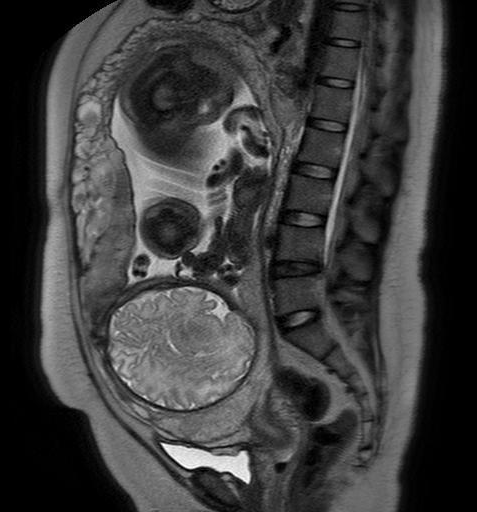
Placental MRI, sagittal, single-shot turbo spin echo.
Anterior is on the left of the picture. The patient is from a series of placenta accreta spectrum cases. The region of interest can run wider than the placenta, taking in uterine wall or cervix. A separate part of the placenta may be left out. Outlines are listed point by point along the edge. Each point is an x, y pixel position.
Region of interest for placenta accreta: outline (119, 163) (125, 166) (131, 194) (131, 244) (120, 290) (96, 327) (95, 348) (107, 372) (138, 406) (153, 414) (201, 413) (232, 399) (255, 363) (254, 327) (242, 292) (257, 252) (263, 274) (270, 369) (275, 390) (296, 428) (288, 456) (270, 455) (246, 443) (200, 446) (161, 436) (127, 408) (97, 371) (82, 328) (78, 270) (99, 191).
The region spans about 55% of the picture's height. It takes up about 6% of the picture's area.